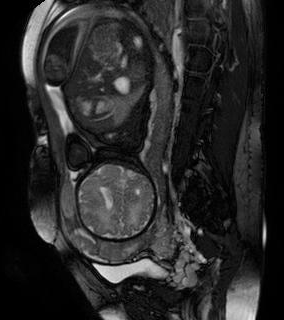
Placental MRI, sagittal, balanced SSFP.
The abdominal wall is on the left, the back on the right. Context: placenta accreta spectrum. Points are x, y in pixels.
Position of the maternal vertebral body: (201, 58).
Position of the fetal trunk: (135, 74).
Position of the fetal brain: (90, 190) and (134, 225).
Position of the myometrium: (165, 193).